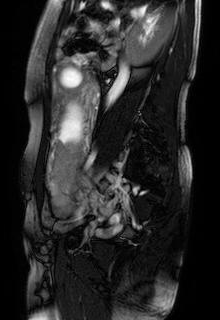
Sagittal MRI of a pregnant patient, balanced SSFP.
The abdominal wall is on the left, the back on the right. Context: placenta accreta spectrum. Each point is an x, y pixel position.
Position of the amniotic fluid: (71, 77).
Position of the paraspinal muscle: (160, 127).
Position of the iliopsoas muscle: (109, 135).
Position of the placenta: (63, 156).
Position of the gluteal muscle: (157, 188).
Position of the hip or thigh muscle: (105, 288) and (74, 293).